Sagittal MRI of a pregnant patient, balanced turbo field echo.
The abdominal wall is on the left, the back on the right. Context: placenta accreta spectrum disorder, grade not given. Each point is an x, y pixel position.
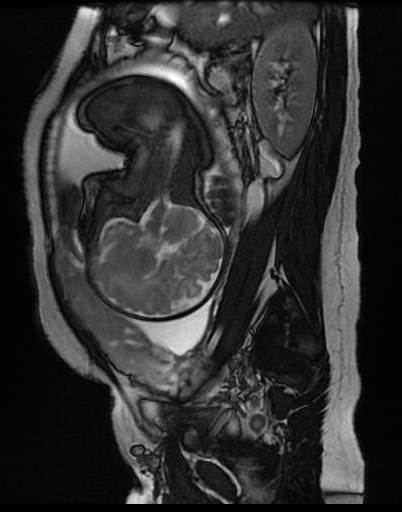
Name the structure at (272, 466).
Gluteal muscle.
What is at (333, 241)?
Subcutaneous fat.
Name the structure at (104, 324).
Placenta.
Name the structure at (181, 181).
Fetal trunk.
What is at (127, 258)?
Fetal brain.